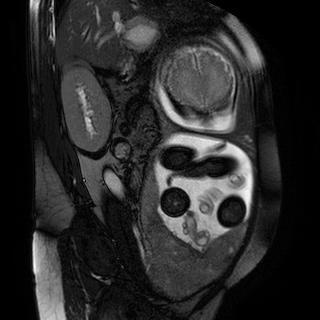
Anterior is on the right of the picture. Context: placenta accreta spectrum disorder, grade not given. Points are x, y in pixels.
MRI of the pelvis in pregnancy, sagittal plane, BTFE (balanced gradient echo).
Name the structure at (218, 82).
Fetal brain.
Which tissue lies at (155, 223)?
Placenta.
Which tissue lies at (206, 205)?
Umbilical cord.
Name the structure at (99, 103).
Maternal kidney.